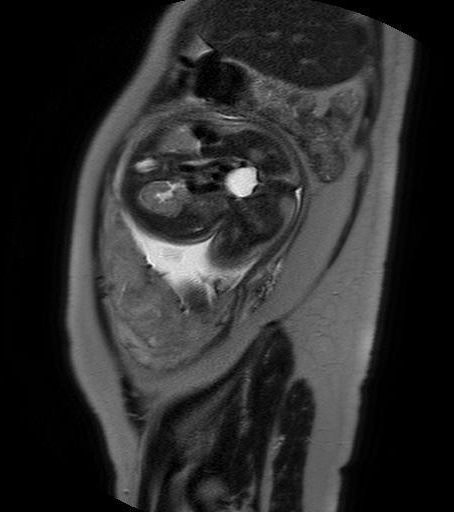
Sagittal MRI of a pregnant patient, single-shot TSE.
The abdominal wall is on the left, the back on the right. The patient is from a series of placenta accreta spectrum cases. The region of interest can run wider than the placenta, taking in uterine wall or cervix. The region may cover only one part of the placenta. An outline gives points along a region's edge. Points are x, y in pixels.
Measurements: The placenta accreta region of interest is at most about 40% as thick as it is long. It fills about 4% of the picture.
Position of the placenta accreta region of interest: outline (113, 198) (134, 249) (189, 316) (207, 313) (222, 290) (236, 284) (219, 336) (187, 363) (158, 371) (135, 361) (118, 336) (101, 260) (105, 207).